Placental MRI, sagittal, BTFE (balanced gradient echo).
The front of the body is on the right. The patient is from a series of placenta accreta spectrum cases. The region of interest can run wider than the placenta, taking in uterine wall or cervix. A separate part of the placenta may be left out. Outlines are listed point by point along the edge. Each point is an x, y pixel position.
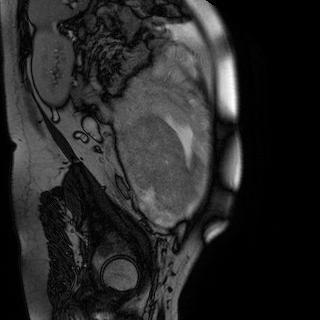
From top to bottom the placenta accreta region of interest covers roughly 35% of the picture. It takes up about 7% of the picture's area.
{"placenta accreta region of interest": "outline 145,109 122,116 114,127 116,140 138,202 147,215 165,224 193,213 205,186 207,162 203,148 194,140 191,163 186,165 170,125"}